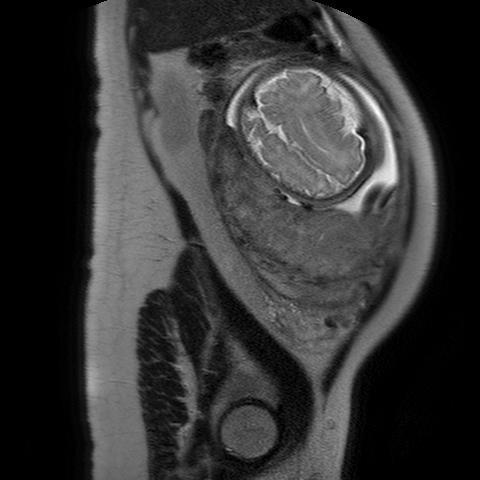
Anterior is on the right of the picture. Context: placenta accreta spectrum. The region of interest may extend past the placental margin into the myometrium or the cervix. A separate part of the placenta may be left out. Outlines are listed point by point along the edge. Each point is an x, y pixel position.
Sagittal MRI of the gravid uterus, single-shot turbo spin echo.
{"region of interest for placenta accreta": "outline 220,116 211,141 211,187 251,269 285,296 315,305 342,302 379,278 394,240 400,195 364,219 300,208 241,157"}
The region fills about 7% of the picture. It is at most about 40% as thick as it is long.